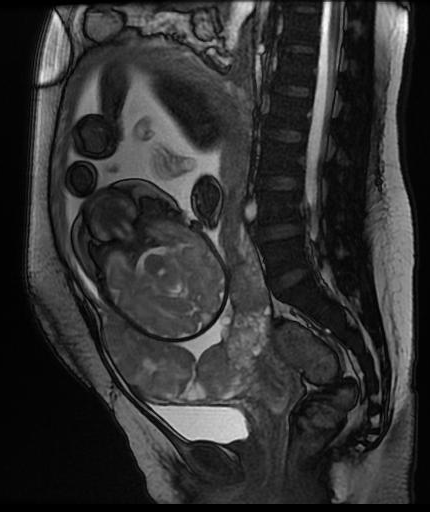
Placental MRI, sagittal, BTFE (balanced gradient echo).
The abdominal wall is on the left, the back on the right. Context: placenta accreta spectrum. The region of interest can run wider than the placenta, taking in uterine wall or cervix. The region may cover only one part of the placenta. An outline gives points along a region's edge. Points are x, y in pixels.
Measurements: The placenta accreta region of interest takes up about 9% of the picture's area. It spans about 70% of the picture's height.
Position of the placenta accreta region of interest: outline 215,76 235,87 251,115 243,206 246,233 256,247 273,309 270,341 299,376 302,387 289,408 267,423 217,403 168,404 135,396 103,344 103,328 93,303 103,304 148,338 186,349 198,363 204,351 227,335 232,309 231,271 220,242 225,218 219,173 222,145 219,124 205,92.